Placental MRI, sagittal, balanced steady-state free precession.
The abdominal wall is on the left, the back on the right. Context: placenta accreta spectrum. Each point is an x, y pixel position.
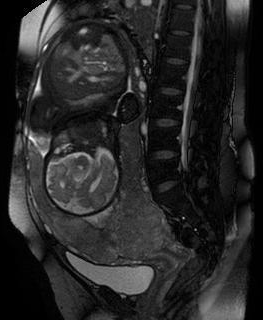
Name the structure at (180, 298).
Rectum or sigmoid colon.
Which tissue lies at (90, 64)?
Fetal trunk.
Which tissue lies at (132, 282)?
Maternal bladder.
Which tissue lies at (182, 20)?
Maternal vertebral body.
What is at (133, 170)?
Placenta.